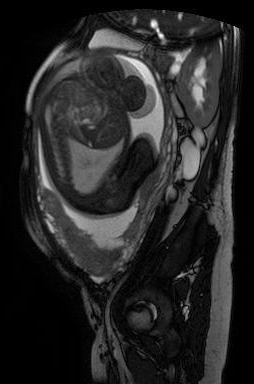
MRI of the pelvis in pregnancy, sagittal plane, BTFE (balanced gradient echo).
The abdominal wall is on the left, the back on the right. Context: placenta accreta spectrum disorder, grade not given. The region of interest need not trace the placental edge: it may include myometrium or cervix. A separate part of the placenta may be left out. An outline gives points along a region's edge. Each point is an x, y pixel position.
Measurements: The placenta accreta region of interest fills about 6% of the picture. From top to bottom the region covers roughly 40% of the picture.
Position of the placenta accreta region of interest: outline 175,125 173,169 139,248 112,277 105,282 96,281 71,261 54,239 40,212 41,192 48,188 77,228 101,249 123,248 135,218 141,187 157,167 166,139.